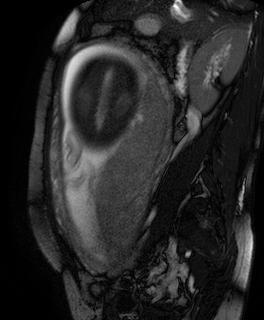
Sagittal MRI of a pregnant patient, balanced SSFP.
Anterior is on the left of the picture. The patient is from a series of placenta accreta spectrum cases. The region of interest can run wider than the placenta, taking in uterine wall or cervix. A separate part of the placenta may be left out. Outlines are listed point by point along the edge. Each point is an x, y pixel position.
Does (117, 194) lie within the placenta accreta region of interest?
Yes, it lies within the region.
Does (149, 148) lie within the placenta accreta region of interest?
Yes, it is inside.
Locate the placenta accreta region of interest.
Placenta accreta region of interest: outline (148, 57) (170, 86) (173, 148) (132, 264) (111, 274) (94, 191) (107, 163) (142, 120) (149, 81).